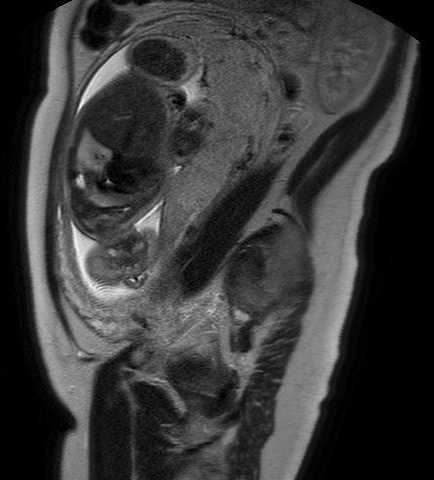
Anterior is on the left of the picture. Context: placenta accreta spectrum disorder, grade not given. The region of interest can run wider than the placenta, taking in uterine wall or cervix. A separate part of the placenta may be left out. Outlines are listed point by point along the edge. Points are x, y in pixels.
Sagittal MRI of a pregnant patient, single-shot fast spin echo.
Position of the placenta accreta region of interest: outline 180,12 219,15 253,33 274,68 282,102 272,137 249,171 220,192 162,266 167,194 217,125 198,48 180,36 143,31 153,20.
At its thickest the region measures about 25% of its long extent. From top to bottom the region covers roughly 55% of the picture.